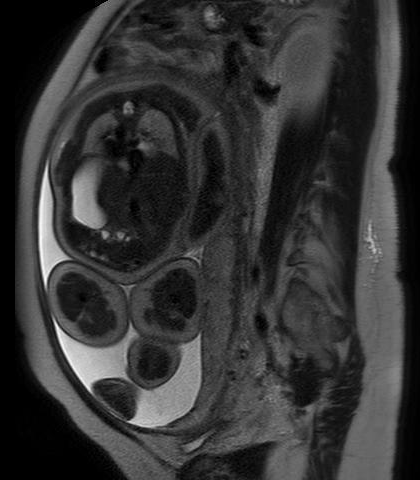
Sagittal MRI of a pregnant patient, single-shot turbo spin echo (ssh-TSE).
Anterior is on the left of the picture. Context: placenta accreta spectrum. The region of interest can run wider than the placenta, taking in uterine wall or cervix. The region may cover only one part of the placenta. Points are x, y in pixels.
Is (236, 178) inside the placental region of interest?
No.
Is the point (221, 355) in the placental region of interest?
Yes, it is inside.